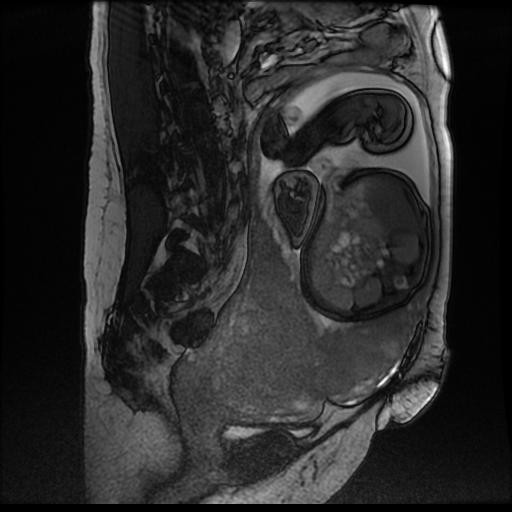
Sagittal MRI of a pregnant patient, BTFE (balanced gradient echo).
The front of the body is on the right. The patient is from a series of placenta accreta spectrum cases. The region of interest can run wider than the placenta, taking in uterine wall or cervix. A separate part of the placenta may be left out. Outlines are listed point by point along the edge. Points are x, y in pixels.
From top to bottom the placental region of interest covers roughly 45% of the picture.
{"placental region of interest": "outline (254, 206) (246, 274) (210, 336) (178, 361) (170, 383) (178, 403) (201, 422) (303, 425) (326, 396) (347, 407) (383, 383) (421, 326) (428, 287) (398, 314) (319, 329) (269, 223)"}